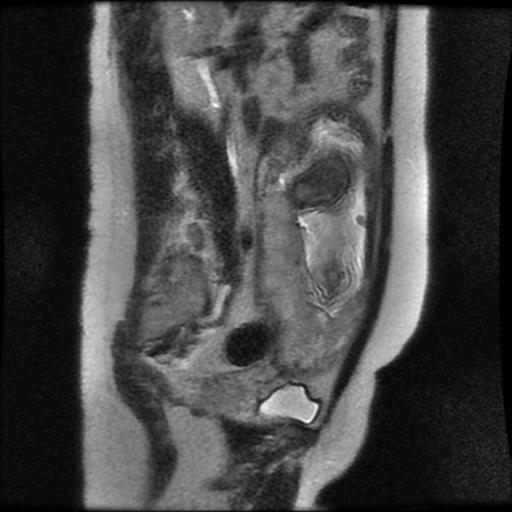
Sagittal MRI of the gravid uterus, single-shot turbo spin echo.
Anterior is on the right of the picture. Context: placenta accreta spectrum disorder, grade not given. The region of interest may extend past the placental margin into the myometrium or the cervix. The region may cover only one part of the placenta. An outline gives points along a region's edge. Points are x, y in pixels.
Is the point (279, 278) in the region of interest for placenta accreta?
Yes, it is inside.
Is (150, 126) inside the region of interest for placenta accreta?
No, it is outside.
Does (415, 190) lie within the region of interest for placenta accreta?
No, it lies outside the region.
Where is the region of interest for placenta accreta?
Region of interest for placenta accreta: outline 279,192 258,195 255,283 274,328 275,368 293,375 329,364 345,350 363,321 368,288 366,281 329,325 320,326 301,286 300,234 286,196.